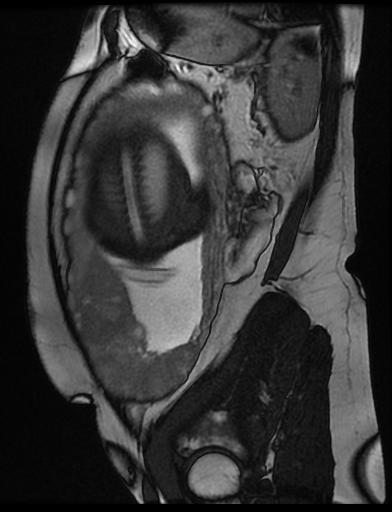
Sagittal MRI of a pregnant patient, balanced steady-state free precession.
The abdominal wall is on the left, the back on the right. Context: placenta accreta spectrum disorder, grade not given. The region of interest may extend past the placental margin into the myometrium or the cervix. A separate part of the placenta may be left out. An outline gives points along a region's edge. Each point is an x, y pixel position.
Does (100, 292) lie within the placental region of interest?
Yes, it is inside.
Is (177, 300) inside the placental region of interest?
No, it lies outside the region.
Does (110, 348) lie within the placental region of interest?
Yes.
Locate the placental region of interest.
Placental region of interest: outline (90, 242) (121, 282) (148, 355) (163, 357) (203, 338) (186, 376) (160, 397) (116, 399) (105, 391) (75, 333) (70, 276).